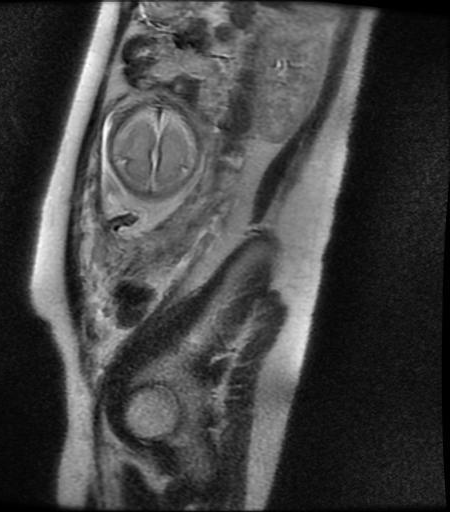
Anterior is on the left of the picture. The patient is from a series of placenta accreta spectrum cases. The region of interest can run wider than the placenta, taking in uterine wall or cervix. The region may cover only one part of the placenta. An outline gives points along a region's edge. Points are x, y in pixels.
Sagittal MRI of the gravid uterus, single-shot turbo spin echo, slices from one side toward the other.
Image 1: placental region of interest, outline 213,168 207,198 193,231 155,269 124,275 96,262 81,240 78,207 86,218 95,219 132,238 146,240 204,182.
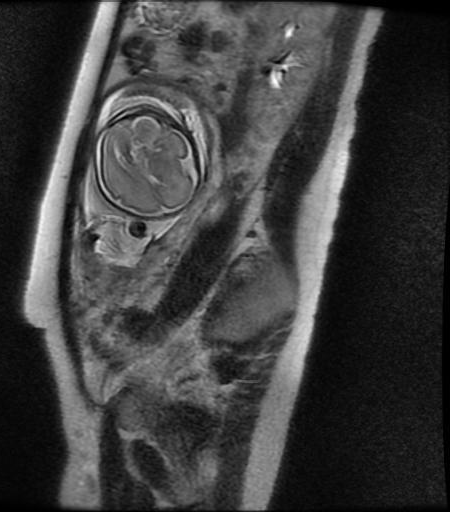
Image 2: region of interest, outline 213,185 187,240 166,271 154,308 132,304 108,307 105,322 87,328 75,297 72,241 76,217 94,248 108,261 129,263 139,259.
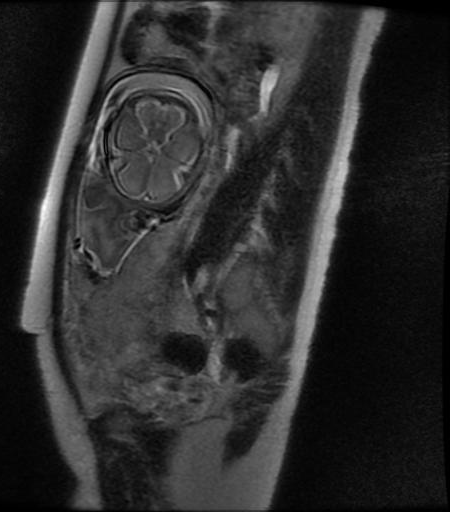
Image 3: region of interest, outline 190,211 158,337 156,385 146,400 112,401 77,373 62,341 69,240 89,271 107,277 148,233.
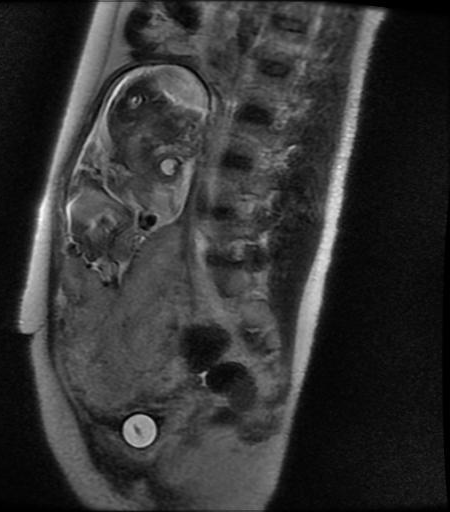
Image 4: region of interest, outline 187,211 192,317 182,334 181,361 193,379 168,406 149,414 103,417 84,410 59,342 58,293 68,244 102,282 116,285 153,235.
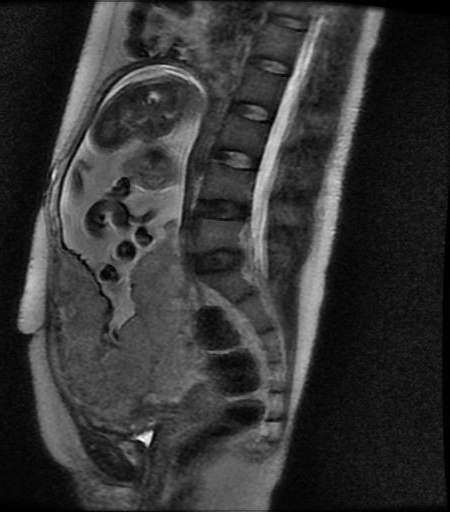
Image 5: region of interest, outline 174,220 185,228 201,374 219,405 201,423 185,426 100,419 71,398 60,370 49,253 56,240 92,272 109,307 104,341 118,344 139,313 132,272.
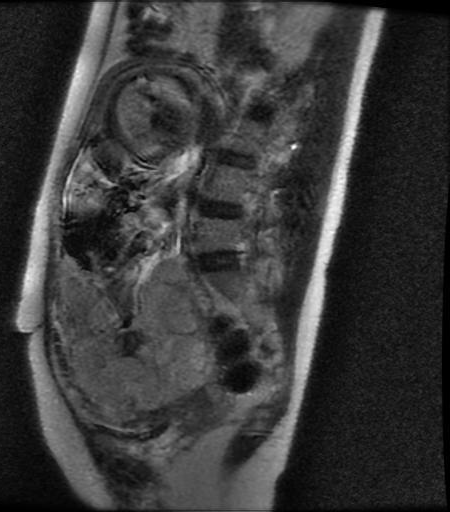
Image 6: region of interest, outline 61,245 126,324 138,318 145,286 163,261 187,259 206,299 210,360 226,386 220,415 197,422 171,413 122,428 76,394 53,355 49,332 49,285.
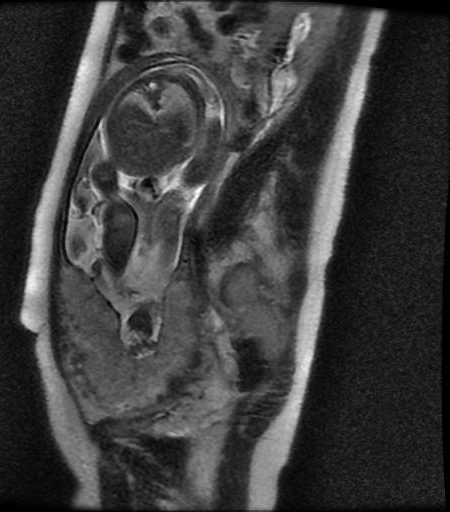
Image 7: region of interest, outline 199,236 216,371 170,411 142,415 110,407 86,391 64,357 56,308 63,267 104,293 125,348 134,356 150,355 163,338 173,283.
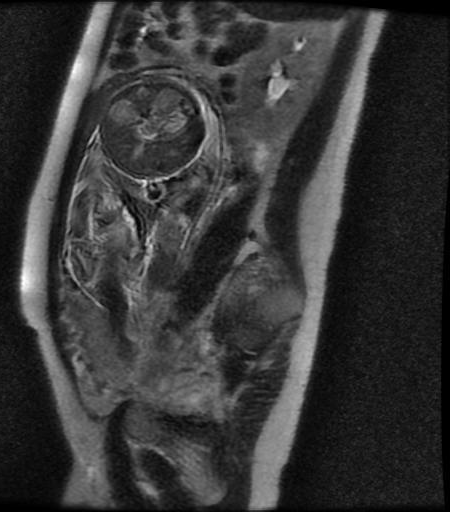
Image 8: region of interest, outline 64,276 105,313 116,350 152,378 149,384 123,397 102,393 70,367 58,330.